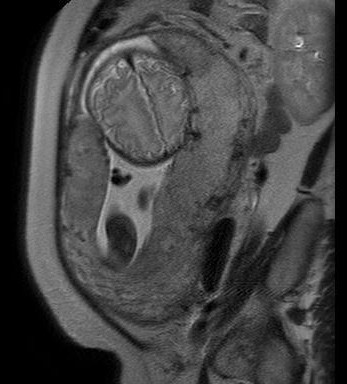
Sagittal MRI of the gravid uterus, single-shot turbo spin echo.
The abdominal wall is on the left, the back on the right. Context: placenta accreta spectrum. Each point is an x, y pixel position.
Position of the fetal brain: (113, 88) and (152, 119).
Position of the maternal bowel: (277, 125).
Position of the placenta: (194, 164) and (150, 265).
Position of the iliopsoas muscle: (250, 270).
Position of the subcutaneous fat: (78, 317).